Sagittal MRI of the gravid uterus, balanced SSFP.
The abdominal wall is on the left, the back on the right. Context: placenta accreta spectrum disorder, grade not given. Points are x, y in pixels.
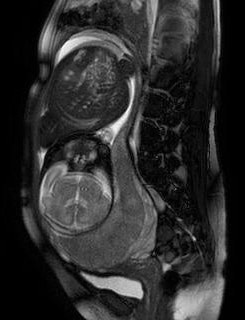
Position of the fetal trunk: (106, 78) and (62, 96).
Position of the placenta: (124, 175).
Position of the maternal vertebral body: (161, 182).
Position of the fetal brain: (82, 187) and (67, 221).
Position of the cervix: (148, 271).
Position of the subcutaneous fat: (187, 300).